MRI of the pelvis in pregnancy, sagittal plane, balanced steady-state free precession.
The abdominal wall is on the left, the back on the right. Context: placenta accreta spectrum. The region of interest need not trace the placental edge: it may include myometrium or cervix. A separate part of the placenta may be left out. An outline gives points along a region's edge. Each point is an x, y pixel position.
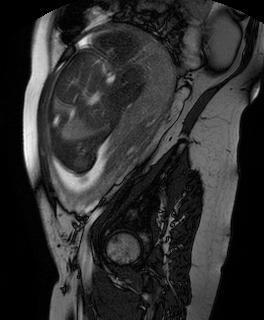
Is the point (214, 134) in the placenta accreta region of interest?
No.
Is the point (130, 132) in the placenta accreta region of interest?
Yes, it is inside.
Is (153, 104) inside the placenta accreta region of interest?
Yes, it is inside.
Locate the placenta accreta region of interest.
Placenta accreta region of interest: outline 128,25 151,34 163,45 175,68 175,84 168,108 155,133 117,177 109,161 111,135 129,105 143,91 149,78 141,54 141,38.